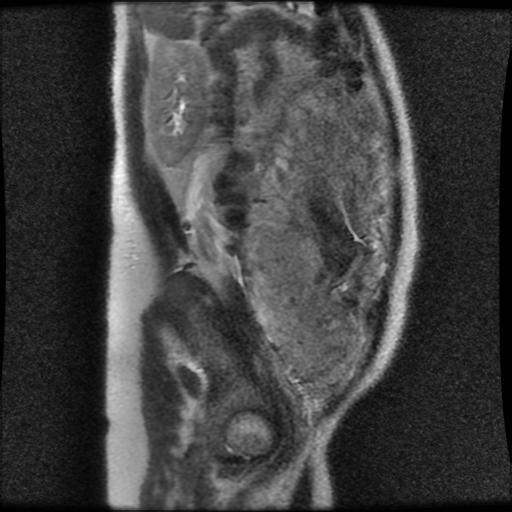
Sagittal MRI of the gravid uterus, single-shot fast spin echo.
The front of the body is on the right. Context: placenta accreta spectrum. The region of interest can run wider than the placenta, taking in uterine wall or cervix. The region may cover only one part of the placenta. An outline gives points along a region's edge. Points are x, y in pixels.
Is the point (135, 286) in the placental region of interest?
No, it lies outside the region.
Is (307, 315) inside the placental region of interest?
Yes, it is inside.
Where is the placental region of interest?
Placental region of interest: outline 268,168 243,232 247,293 284,363 316,392 356,370 368,331 362,309 343,290 310,275 312,245 288,187.